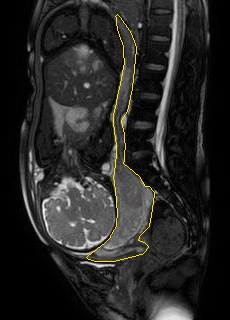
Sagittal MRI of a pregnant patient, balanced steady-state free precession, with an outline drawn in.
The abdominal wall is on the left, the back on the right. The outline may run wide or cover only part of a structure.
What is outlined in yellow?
The placenta accreta region of interest. It takes up about 5% of the picture's area. At its thickest the region measures about 15% of its long extent.